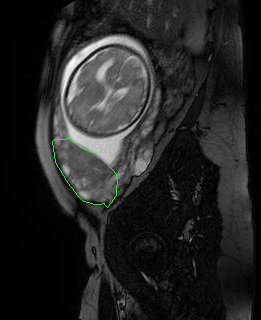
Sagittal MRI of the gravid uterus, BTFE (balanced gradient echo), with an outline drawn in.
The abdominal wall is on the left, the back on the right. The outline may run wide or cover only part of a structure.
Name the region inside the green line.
The region of interest for placenta accreta. It spans about 20% of the picture's height.